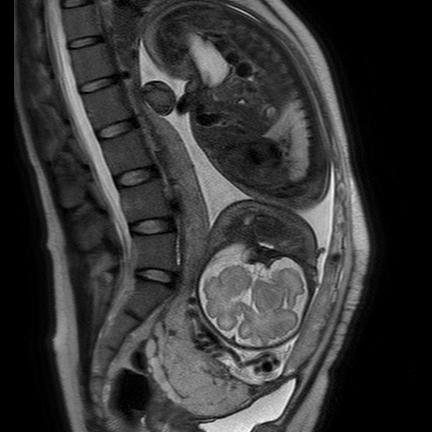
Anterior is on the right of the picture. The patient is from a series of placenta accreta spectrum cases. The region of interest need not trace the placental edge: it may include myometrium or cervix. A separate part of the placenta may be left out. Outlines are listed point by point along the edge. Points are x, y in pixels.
Sagittal MRI of a pregnant patient, single-shot turbo spin echo (ssh-TSE).
- The region of interest for placenta accreta takes up about 7% of the picture's area.
Region of interest for placenta accreta: outline (153, 115) (152, 135) (180, 205) (183, 274) (176, 295) (150, 338) (147, 362) (152, 395) (147, 415) (152, 420) (188, 422) (219, 417) (257, 399) (291, 376) (308, 359) (332, 311) (341, 274) (333, 256) (302, 336) (285, 371) (275, 381) (238, 382) (223, 364) (195, 347) (185, 309) (193, 271) (207, 234) (205, 208) (181, 139) (169, 124).